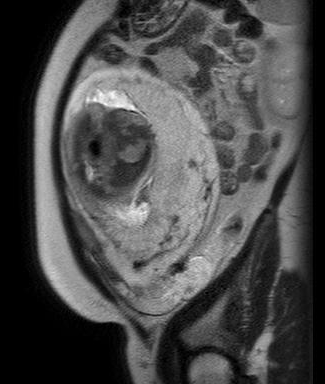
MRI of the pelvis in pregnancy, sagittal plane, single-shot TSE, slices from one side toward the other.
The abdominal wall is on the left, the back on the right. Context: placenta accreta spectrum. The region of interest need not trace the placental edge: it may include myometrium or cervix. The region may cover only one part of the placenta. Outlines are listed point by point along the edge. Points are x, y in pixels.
Image 1: region of interest for placenta accreta, outline 102,69 146,69 173,85 202,119 216,160 217,199 207,228 182,262 164,276 136,267 113,245 114,228 146,224 157,175 157,146 150,121 129,96 93,84.
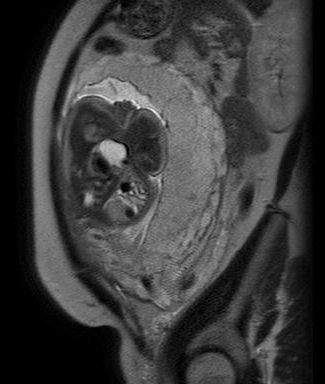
Image 2: region of interest, outline 123,53 153,57 186,72 208,94 222,129 222,186 208,238 170,307 127,293 107,271 134,259 159,207 172,147 166,114 149,94 117,76 76,81 103,58.
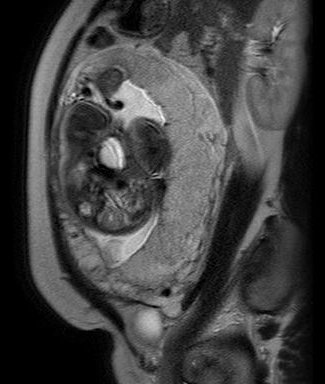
Image 3: region of interest, outline 119,48 146,52 191,73 206,87 222,121 226,155 204,266 170,308 101,292 103,272 126,261 151,233 171,168 166,120 128,63 93,58 91,65 85,65 92,56.
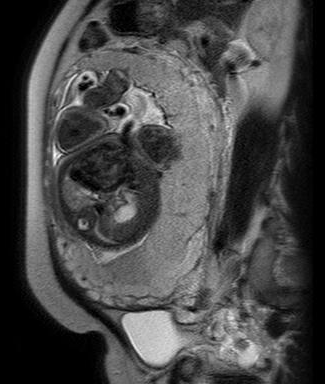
Image 4: region of interest, outline 135,40 174,51 200,73 218,105 220,147 207,255 186,300 172,309 115,309 86,294 105,264 146,242 163,210 163,177 181,147 163,100 147,84 135,80 127,69 82,61 101,49.
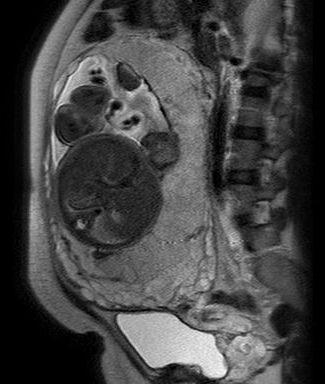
Image 5: region of interest, outline 140,35 173,42 191,53 206,86 215,270 204,293 174,313 106,310 75,289 85,261 115,258 152,231 163,208 167,177 181,153 181,138 149,79 127,60 92,49 114,38.
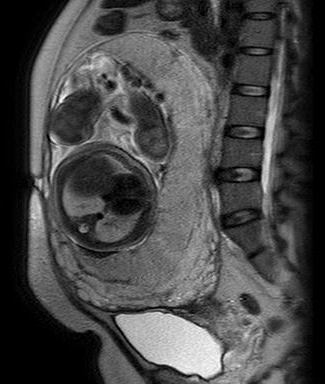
Image 6: region of interest, outline 139,34 172,46 210,77 215,90 217,122 208,153 207,185 218,269 210,292 192,307 120,313 92,306 73,291 56,261 48,232 48,201 67,240 80,246 107,252 131,250 149,237 177,138 149,77 102,45.
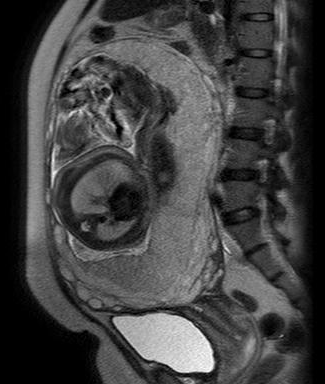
Image 7: region of interest, outline 124,39 168,45 190,59 214,86 220,120 207,203 222,259 219,284 255,322 258,344 250,362 234,363 195,320 175,312 88,307 69,289 53,257 49,204 76,260 135,257 146,250 155,216 181,184 181,159 170,124 175,104 129,59 103,46.
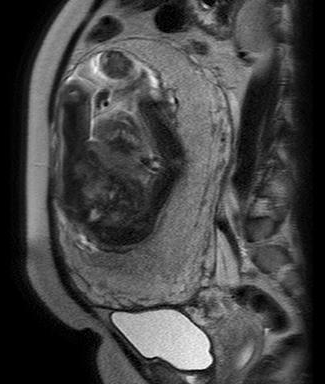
Image 8: region of interest, outline 150,38 185,49 206,63 231,119 216,212 216,266 207,290 237,302 260,325 259,351 249,363 219,360 203,329 177,308 128,311 98,306 76,286 60,248 57,199 80,244 98,252 123,253 158,233 183,186 188,159 157,74 127,51 103,46.
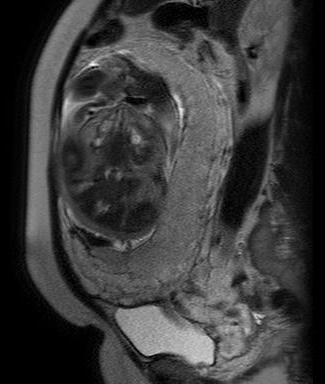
Image 9: region of interest, outline 121,46 170,49 206,73 221,90 233,133 201,280 162,301 130,306 85,289 71,264 62,223 64,217 87,244 123,252 151,238 164,211 186,109 173,82.
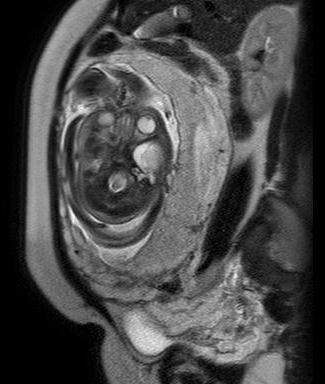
Image 10: region of interest, outline 130,51 169,59 215,93 232,159 202,241 197,285 178,296 138,302 97,297 70,258 65,233 69,225 97,256 118,266 144,248 169,203 181,142 178,114 170,97 150,77 110,57.
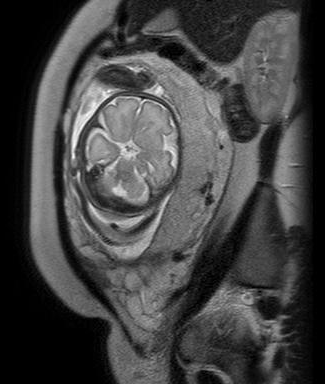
Image 11: region of interest, outline 146,54 166,58 218,93 224,128 234,142 215,213 199,238 184,287 161,306 142,311 104,284 94,267 137,261 153,240 182,179 181,113 146,66 128,63 131,56.
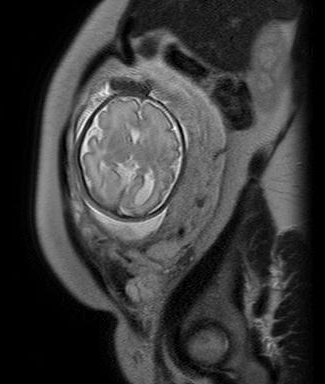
Image 12: region of interest, outline 160,69 175,72 218,109 225,168 219,203 202,237 177,265 160,273 133,274 114,261 127,240 148,241 163,226 187,167 190,146 181,115 143,73.